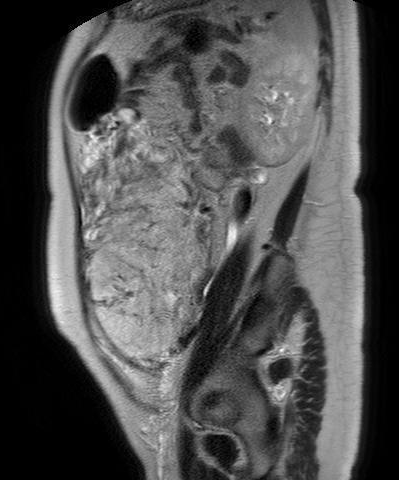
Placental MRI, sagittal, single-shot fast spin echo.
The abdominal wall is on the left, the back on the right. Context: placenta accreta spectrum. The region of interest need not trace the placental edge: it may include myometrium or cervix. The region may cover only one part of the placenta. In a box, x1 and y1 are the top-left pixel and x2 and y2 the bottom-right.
- From top to bottom the placenta accreta region of interest covers roughly 40% of the picture.
Placenta accreta region of interest: box x1=89 y1=175 x2=211 y2=366.